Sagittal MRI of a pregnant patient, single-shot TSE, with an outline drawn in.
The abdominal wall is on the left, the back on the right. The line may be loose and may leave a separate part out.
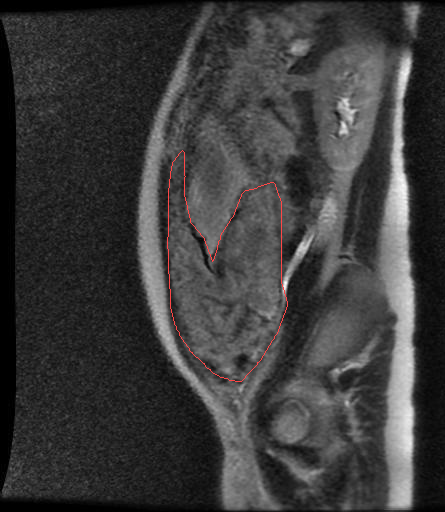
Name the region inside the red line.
The region of interest for placenta accreta. It fills about 7% of the picture.